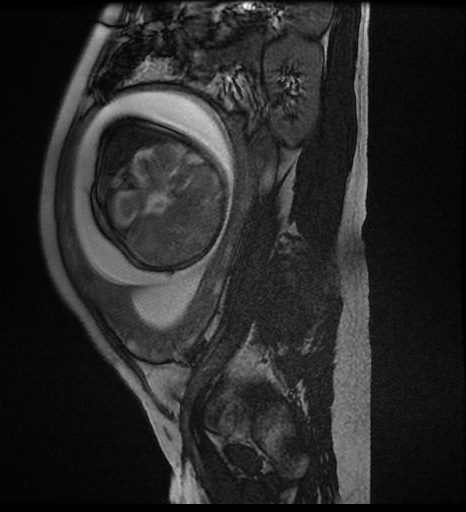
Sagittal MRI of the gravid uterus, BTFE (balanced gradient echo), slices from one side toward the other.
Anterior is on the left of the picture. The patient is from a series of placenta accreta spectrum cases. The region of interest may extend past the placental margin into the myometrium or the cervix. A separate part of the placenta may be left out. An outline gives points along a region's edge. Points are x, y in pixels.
Image 1: region of interest for placenta accreta, outline 229,242 229,264 214,309 200,334 178,358 158,364 138,358 92,304 86,283 95,268 106,279 134,286 126,296 145,324 159,330 170,328 184,316 212,260.
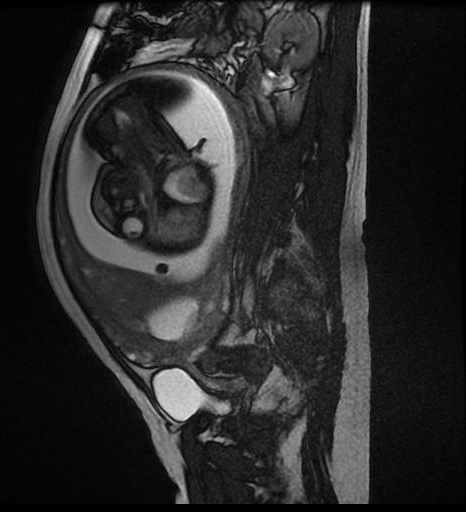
Image 2: region of interest, outline 66,204 71,230 91,257 102,265 164,279 171,285 169,296 141,318 158,339 182,340 196,333 201,304 189,297 173,296 173,288 204,281 230,236 228,316 203,352 175,365 142,365 107,335 80,298 64,264 56,228 57,212.
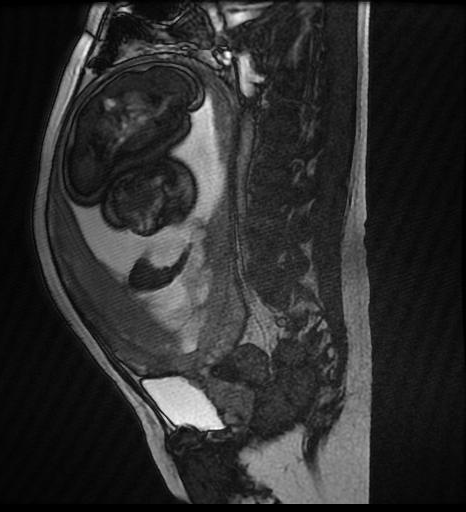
Image 3: region of interest, outline 196,59 235,88 239,103 234,163 234,253 237,280 247,313 236,344 208,370 210,388 195,386 177,373 143,376 116,357 62,284 46,218 56,189 87,248 168,332 179,339 179,345 172,353 187,354 197,348 207,315 207,302 212,295 212,270 205,267 204,238 211,234 210,222 230,194 230,171 222,157 212,88.
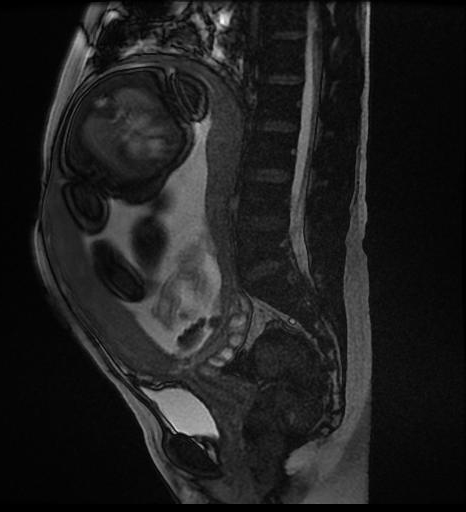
Image 4: region of interest, outline 220,85 232,94 241,126 232,229 238,276 250,306 246,333 222,365 229,377 250,385 253,398 241,415 184,383 147,383 122,368 63,295 41,228 45,195 52,182 77,227 85,262 138,332 177,358 192,354 206,342 220,317 221,277 206,203 207,142.
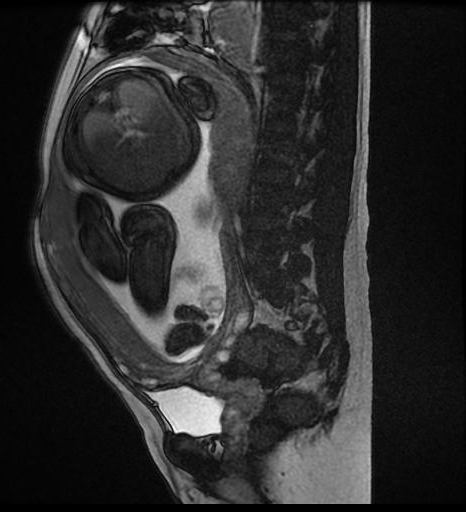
Image 5: region of interest, outline 169,48 189,51 229,66 240,80 253,112 252,164 231,230 249,315 243,331 222,359 219,382 210,392 201,392 191,385 135,383 126,377 65,301 47,263 41,238 54,153 69,198 70,243 84,269 152,354 178,364 199,359 205,352 223,318 227,297 220,253 223,223 208,177 215,126 206,82 198,74 146,52.
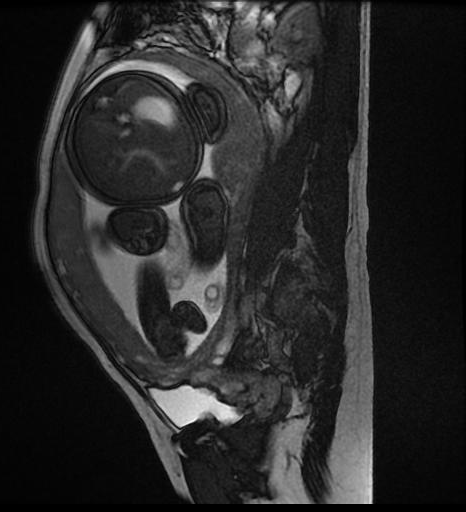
Image 6: region of interest, outline 146,49 183,52 228,73 252,100 264,131 265,163 251,198 237,270 238,331 217,379 198,386 185,381 166,387 134,373 79,316 51,261 46,216 60,158 77,188 91,259 123,318 156,360 192,355 222,310 228,294 227,237 233,193 221,177 215,151 231,124 230,105 218,89 181,68 124,57.
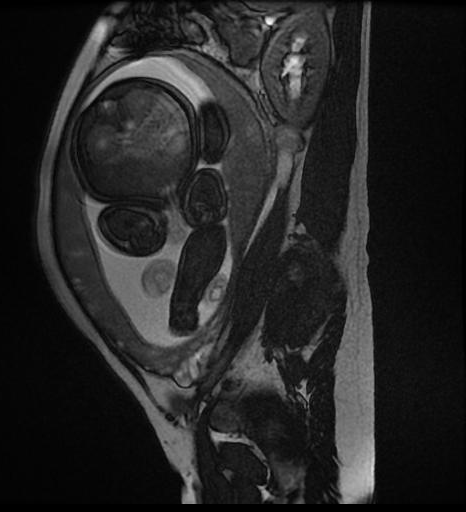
Image 7: region of interest, outline 186,51 223,69 248,91 270,130 274,173 245,241 221,337 203,375 184,387 169,375 147,369 127,354 104,332 72,292 61,259 56,203 58,163 64,144 105,286 120,309 148,345 182,347 201,334 224,298 233,267 230,213 223,171 229,135 228,120 217,100 174,56.
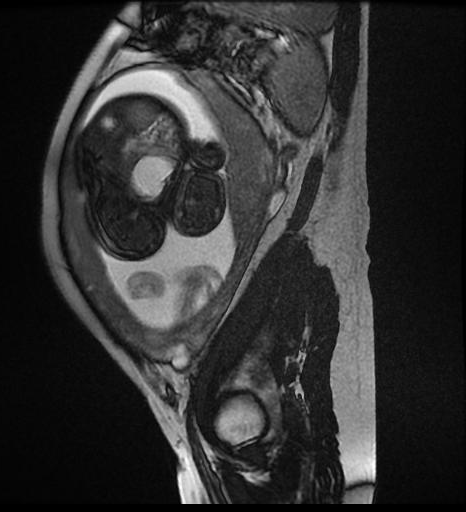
Image 8: region of interest, outline 192,74 212,78 252,112 280,155 286,176 280,204 260,232 228,305 195,358 181,370 120,342 93,304 68,249 62,187 64,167 72,159 96,251 118,296 138,322 157,332 170,332 203,311 231,271 237,235 230,199 230,145 209,97 190,82.
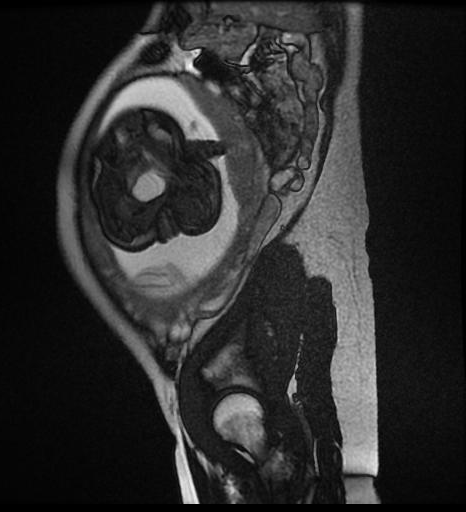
Image 9: region of interest, outline 185,73 212,85 246,120 262,148 266,191 280,202 277,217 229,298 219,309 195,319 184,339 160,345 154,334 133,321 117,300 82,240 81,157 94,130 89,198 119,273 132,290 149,298 162,299 182,295 205,281 219,265 237,231 238,198 232,186 226,145 193,95.